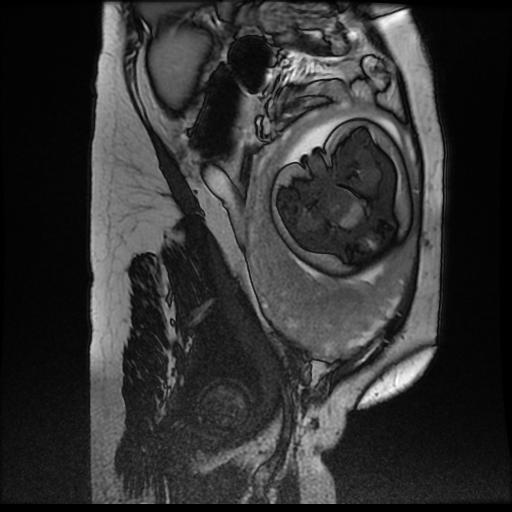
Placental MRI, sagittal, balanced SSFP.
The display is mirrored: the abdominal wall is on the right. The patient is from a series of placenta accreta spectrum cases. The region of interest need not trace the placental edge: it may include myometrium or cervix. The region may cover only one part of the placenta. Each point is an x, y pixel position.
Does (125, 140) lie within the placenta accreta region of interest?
No, it is outside.
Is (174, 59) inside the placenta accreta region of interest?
No.
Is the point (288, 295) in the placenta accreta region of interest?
Yes, it is inside.